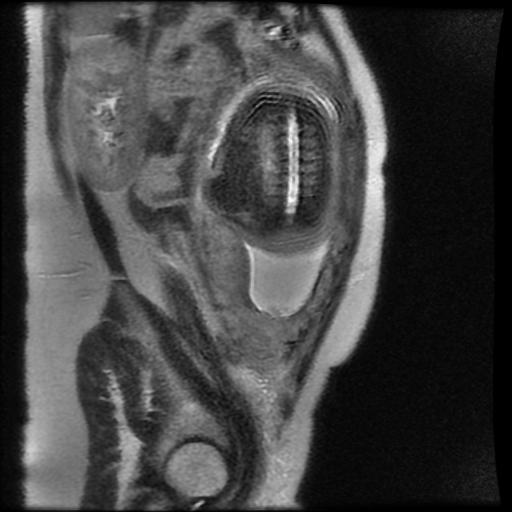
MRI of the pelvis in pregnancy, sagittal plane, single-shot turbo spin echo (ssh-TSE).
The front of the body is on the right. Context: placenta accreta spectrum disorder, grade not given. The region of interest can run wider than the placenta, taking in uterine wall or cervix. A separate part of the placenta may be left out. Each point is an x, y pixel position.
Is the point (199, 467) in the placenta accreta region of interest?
No, it is outside.
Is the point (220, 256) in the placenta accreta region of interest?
Yes.